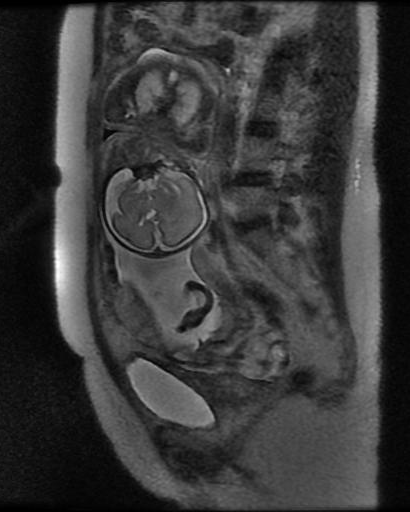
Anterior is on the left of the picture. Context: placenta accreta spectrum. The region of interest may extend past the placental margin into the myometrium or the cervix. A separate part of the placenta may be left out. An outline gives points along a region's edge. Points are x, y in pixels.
Placental MRI, sagittal, single-shot turbo spin echo.
The placental region of interest fills about 5% of the picture.
Placental region of interest: outline (219, 199) (222, 230) (234, 268) (283, 335) (287, 362) (277, 380) (230, 373) (202, 375) (174, 363) (111, 309) (100, 284) (119, 287) (124, 279) (139, 296) (165, 346) (173, 351) (206, 342) (217, 327) (221, 305) (219, 291) (199, 272) (194, 247).